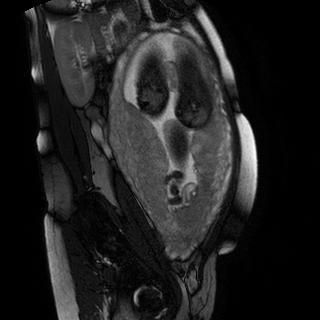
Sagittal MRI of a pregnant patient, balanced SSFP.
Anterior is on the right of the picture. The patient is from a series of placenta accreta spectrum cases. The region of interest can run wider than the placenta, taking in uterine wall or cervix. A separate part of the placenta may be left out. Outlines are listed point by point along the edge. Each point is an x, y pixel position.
The placental region of interest fills about 10% of the picture.
Position of the placental region of interest: outline (120, 100) (113, 100) (109, 109) (108, 139) (113, 155) (167, 254) (171, 259) (185, 258) (211, 224) (228, 184) (232, 154) (226, 112) (219, 107) (208, 127) (194, 135) (191, 150) (197, 168) (197, 192) (188, 208) (170, 210) (164, 196) (167, 163) (156, 131) (144, 116).